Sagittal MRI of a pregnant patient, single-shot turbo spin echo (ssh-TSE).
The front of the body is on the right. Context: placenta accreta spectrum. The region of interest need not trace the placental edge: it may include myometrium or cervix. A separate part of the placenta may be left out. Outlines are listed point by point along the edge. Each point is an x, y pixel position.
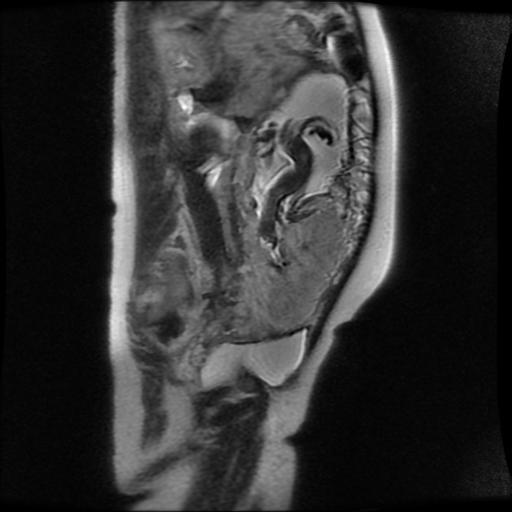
The placenta accreta region of interest fills about 6% of the picture.
{"placenta accreta region of interest": "outline 254,126 244,134 236,154 234,211 240,258 228,289 225,335 228,342 237,344 270,340 305,326 342,267 368,200 362,166 329,194 296,211 284,235 283,262 279,266 271,263 256,240 247,184"}